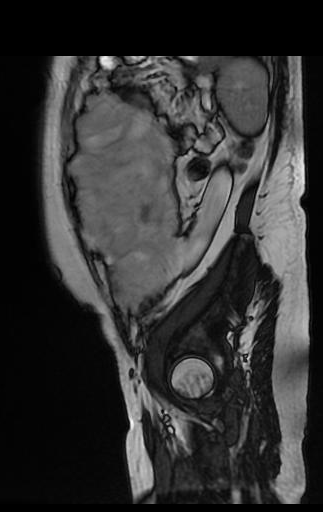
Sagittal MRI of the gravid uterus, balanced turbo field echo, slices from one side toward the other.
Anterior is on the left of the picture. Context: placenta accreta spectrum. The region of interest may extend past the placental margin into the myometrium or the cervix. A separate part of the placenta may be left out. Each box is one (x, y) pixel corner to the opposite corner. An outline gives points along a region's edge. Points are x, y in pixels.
Image 1: placental region of interest, box (70, 93) to (178, 304).
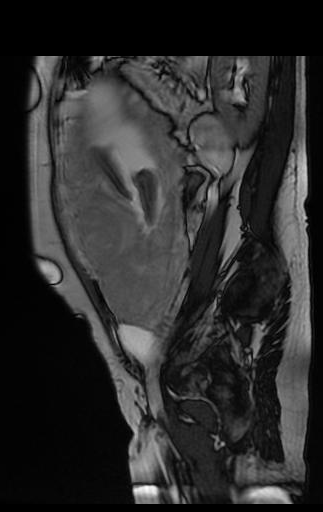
Image 2: region of interest, outline 125,91 167,119 184,154 182,198 188,257 178,287 165,306 165,326 156,335 138,325 117,322 92,274 66,241 59,219 54,118 70,107 80,112 94,173 127,203 141,226 152,229 166,211 169,191.
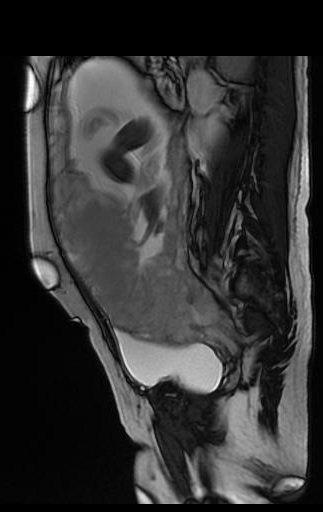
Image 3: region of interest, outline 179,129 192,181 188,262 194,275 218,294 233,317 226,358 203,342 169,347 139,341 114,326 66,256 52,220 54,193 83,193 114,204 128,218 126,245 134,250 140,272 148,259 161,252 171,190 169,151 171,138.
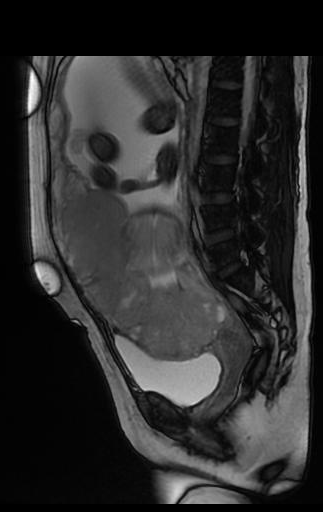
Image 4: region of interest, outline 71,188 97,190 119,202 126,212 120,231 125,266 140,273 153,290 177,285 177,265 185,250 179,207 183,190 189,202 193,247 210,283 250,331 254,341 250,352 236,366 223,364 211,352 178,361 158,359 115,330 84,294 55,243 51,202 56,194.
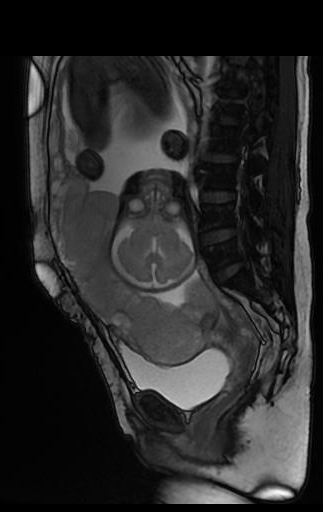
Image 5: region of interest, outline 57,157 86,191 116,199 106,260 129,292 180,307 190,283 205,271 249,311 261,340 246,373 234,377 217,346 161,368 132,350 80,297 51,229 49,163.
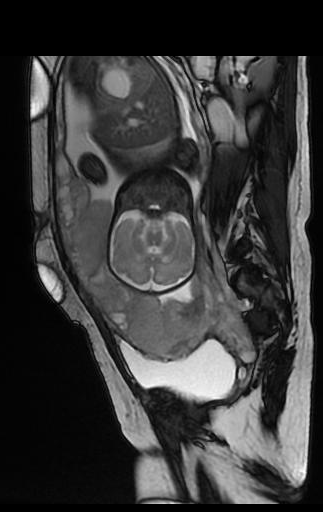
Image 6: region of interest, outline 61,148 87,183 88,205 111,202 104,245 111,276 132,291 155,297 159,304 169,300 188,304 193,299 193,276 203,249 210,271 245,331 246,353 228,353 217,339 210,338 181,360 151,361 117,335 82,286 65,248 56,193.
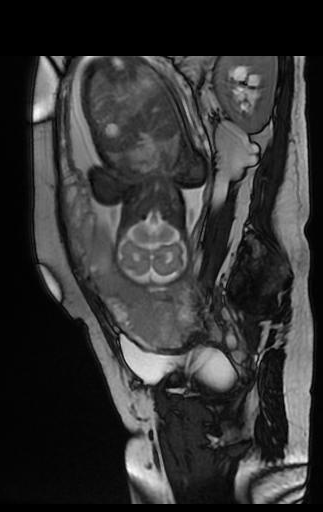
Image 7: region of interest, outline 72,168 85,185 88,208 110,246 116,270 130,286 150,293 167,292 189,273 192,262 194,288 203,305 203,332 187,351 144,351 123,334 91,289 82,274 66,217 63,176.
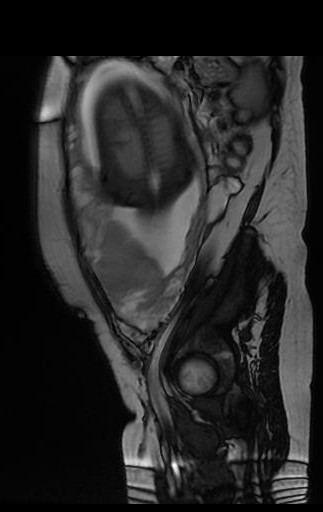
Image 8: region of interest, outline 72,135 106,205 108,222 121,225 145,255 155,260 164,277 182,267 188,236 203,202 200,236 186,279 168,316 149,331 138,331 116,316 83,250 76,228.